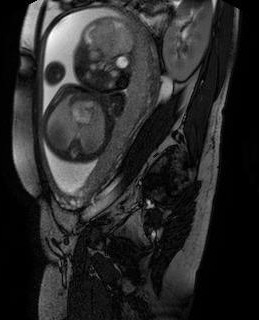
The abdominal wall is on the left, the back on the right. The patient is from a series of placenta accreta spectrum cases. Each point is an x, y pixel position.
Placental MRI, sagittal, BTFE (balanced gradient echo).
Position of the fetal trunk: (113, 40).
Position of the amniotic fluid: (61, 42).
Position of the placenta: (134, 101).
Position of the fetal brain: (69, 118).
Position of the gluteal muscle: (181, 202).
Position of the subcutaneous fat: (176, 274).
Position of the hip or thigh muscle: (80, 295).